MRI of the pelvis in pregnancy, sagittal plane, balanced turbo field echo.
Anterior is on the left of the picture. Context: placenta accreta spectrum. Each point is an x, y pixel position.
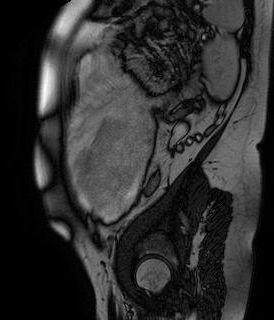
Maternal bowel: (172, 116).
Placenta: (109, 130) and (139, 150).
Subcutaneous fat: (235, 148) and (238, 226).
Gluteal muscle: (192, 187) and (216, 289).